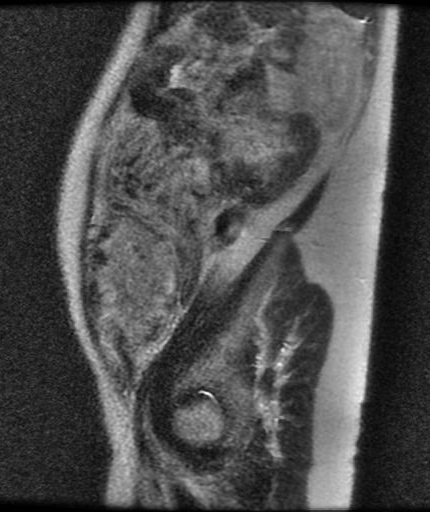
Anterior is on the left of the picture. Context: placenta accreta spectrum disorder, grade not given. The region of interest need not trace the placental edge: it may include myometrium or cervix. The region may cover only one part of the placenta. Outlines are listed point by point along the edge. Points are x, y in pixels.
Placental MRI, sagittal, single-shot turbo spin echo.
The region of interest for placenta accreta takes up about 5% of the picture's area. From top to bottom the region covers roughly 30% of the picture.
Region of interest for placenta accreta: outline 119,190 152,212 176,247 180,285 171,320 148,348 116,349 92,315 100,202.